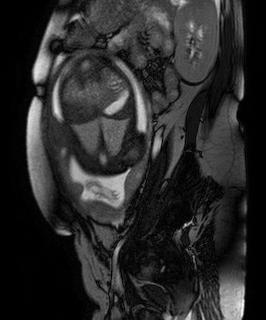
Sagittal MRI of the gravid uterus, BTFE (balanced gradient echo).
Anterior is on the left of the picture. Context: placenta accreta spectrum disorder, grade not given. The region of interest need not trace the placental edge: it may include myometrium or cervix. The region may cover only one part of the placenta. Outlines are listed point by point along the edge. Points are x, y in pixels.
Measurements: From top to bottom the placental region of interest covers roughly 25% of the picture.
Position of the placental region of interest: outline 149,150 145,170 138,187 127,202 123,220 118,226 96,220 90,216 73,197 67,187 66,181 80,184 80,193 83,200 93,200 111,209 117,209 124,202 125,179.